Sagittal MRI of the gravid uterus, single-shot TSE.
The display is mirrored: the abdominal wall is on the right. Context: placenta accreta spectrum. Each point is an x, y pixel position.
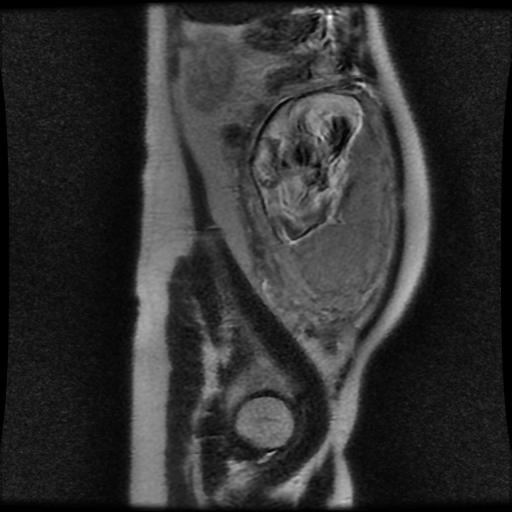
Maternal liver: (205, 47).
Placenta: (313, 279).
Gluteal muscle: (184, 337).
Subcutaneous fat: (152, 392).
Femoral head: (274, 429).